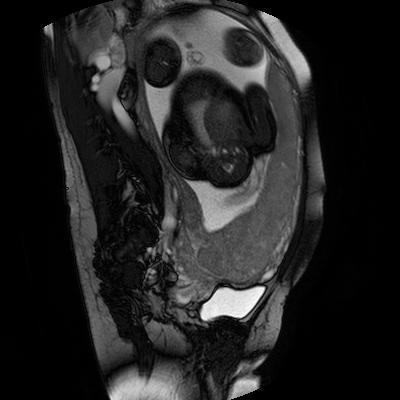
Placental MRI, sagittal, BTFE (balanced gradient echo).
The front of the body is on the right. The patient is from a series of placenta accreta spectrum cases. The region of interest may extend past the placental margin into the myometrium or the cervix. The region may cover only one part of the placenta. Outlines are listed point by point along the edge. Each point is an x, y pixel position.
Placenta accreta region of interest: outline (274, 54) (267, 84) (276, 143) (258, 199) (225, 226) (204, 233) (200, 205) (179, 179) (173, 248) (195, 301) (209, 296) (221, 282) (237, 288) (267, 282) (285, 256) (301, 188) (303, 138) (296, 85).
The region spans about 60% of the picture's height. It takes up about 8% of the picture's area.